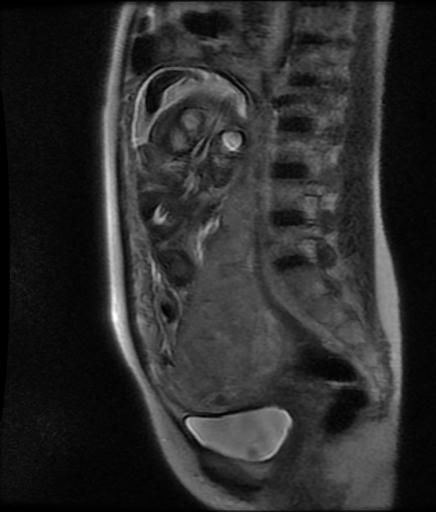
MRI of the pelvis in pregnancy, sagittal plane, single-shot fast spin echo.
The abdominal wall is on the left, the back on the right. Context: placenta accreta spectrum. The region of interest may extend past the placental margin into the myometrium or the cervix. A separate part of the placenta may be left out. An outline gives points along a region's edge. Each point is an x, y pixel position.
Placenta accreta region of interest: outline (249, 173) (256, 178) (260, 277) (288, 338) (290, 375) (328, 389) (314, 414) (278, 403) (194, 413) (176, 404) (166, 386) (208, 240) (236, 182).
Measurements: The region is at most about 45% as thick as it is long. From top to bottom the region covers roughly 45% of the picture.